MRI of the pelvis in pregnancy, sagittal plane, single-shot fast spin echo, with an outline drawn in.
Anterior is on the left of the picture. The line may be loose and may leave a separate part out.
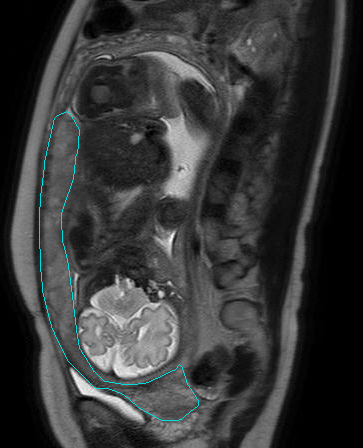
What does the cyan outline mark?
The placenta accreta region of interest. It fills about 5% of the picture.